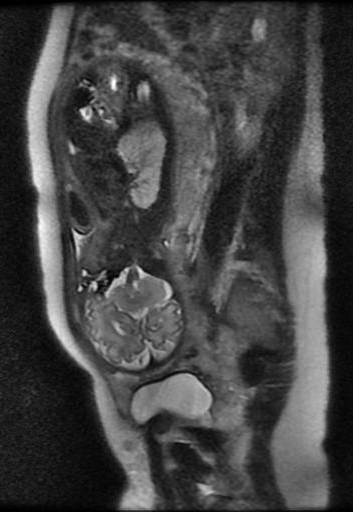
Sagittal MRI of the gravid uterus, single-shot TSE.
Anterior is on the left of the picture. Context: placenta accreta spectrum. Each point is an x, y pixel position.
Position of the paraspinal muscle: (282, 120).
Position of the amniotic fluid: (150, 146).
Position of the fetal brain: (100, 333).
Position of the myometrium: (192, 344).
Position of the subcutaneous fat: (292, 455).